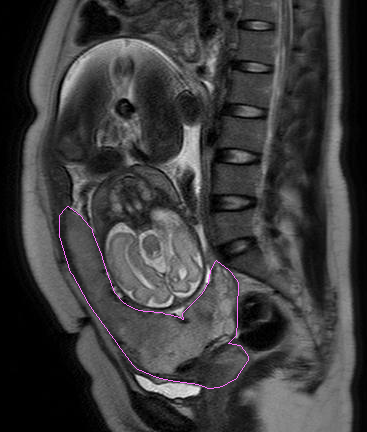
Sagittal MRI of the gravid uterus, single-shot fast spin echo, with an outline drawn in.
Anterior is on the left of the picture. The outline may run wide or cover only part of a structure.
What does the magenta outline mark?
The region of interest for placenta accreta. From top to bottom the region covers roughly 40% of the picture. It takes up about 8% of the picture's area.